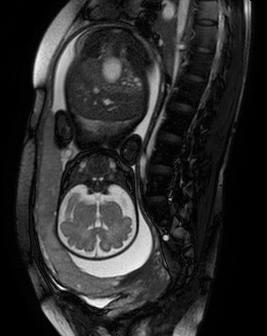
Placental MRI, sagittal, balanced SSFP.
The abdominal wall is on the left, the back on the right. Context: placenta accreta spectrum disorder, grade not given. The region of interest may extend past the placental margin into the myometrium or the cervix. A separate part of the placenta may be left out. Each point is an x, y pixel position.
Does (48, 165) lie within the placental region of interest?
Yes.
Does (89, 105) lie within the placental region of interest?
No, it lies outside the region.
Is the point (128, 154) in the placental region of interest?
No.